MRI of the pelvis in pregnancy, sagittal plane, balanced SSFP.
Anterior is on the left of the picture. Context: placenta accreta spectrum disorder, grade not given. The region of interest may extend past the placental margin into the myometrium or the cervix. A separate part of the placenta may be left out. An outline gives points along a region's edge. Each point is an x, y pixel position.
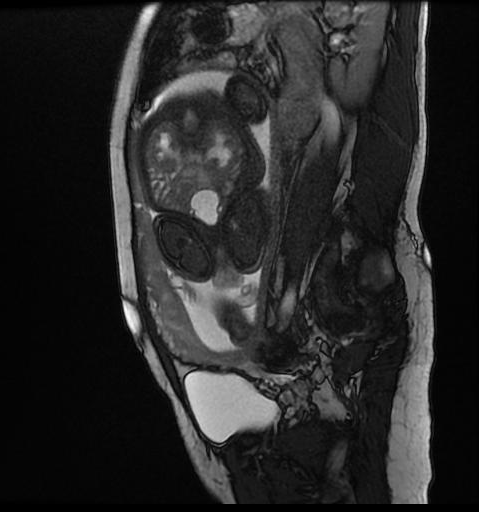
From top to bottom the placental region of interest covers roughly 45% of the picture.
Position of the placental region of interest: outline (134, 136) (141, 195) (166, 281) (206, 346) (250, 354) (251, 365) (236, 371) (190, 365) (171, 355) (152, 324) (128, 161).